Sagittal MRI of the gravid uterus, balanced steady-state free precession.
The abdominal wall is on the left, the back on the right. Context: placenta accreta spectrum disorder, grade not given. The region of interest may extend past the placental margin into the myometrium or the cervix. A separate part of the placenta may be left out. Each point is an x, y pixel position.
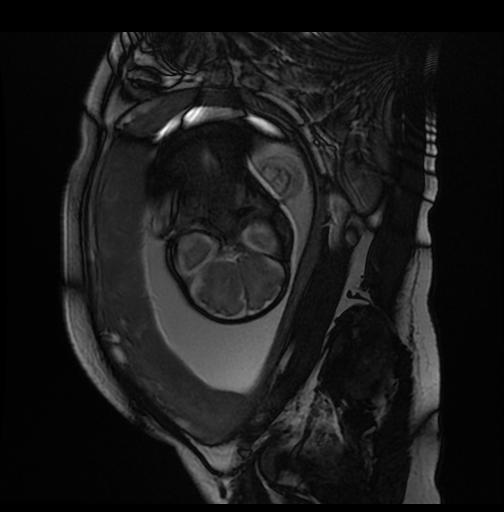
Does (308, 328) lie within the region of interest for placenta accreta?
No, it is outside.
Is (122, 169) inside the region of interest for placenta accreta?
Yes, it is inside.
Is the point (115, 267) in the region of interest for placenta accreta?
Yes, it lies within the region.